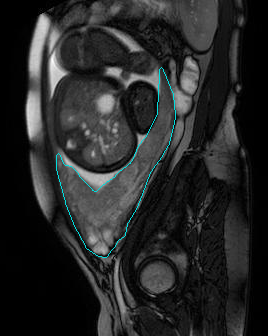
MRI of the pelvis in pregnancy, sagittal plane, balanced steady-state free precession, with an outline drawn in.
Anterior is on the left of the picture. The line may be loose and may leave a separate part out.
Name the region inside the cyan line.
The placenta accreta region of interest. It fills about 7% of the picture.